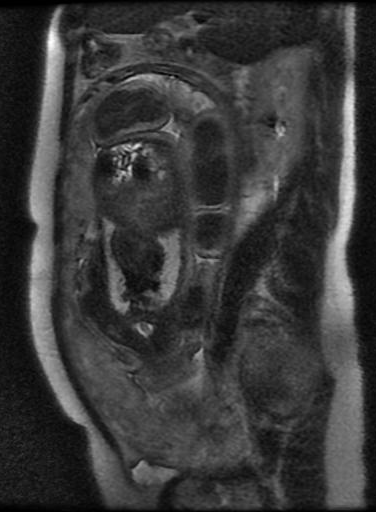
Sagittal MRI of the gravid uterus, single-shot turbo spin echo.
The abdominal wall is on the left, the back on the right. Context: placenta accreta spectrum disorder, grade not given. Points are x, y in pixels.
Position of the maternal kidney: (277, 154).
Position of the iliopsoas muscle: (248, 256).
Position of the paraspinal muscle: (300, 267).
Position of the fetal limb: (139, 271).
Position of the gluteal muscle: (301, 473).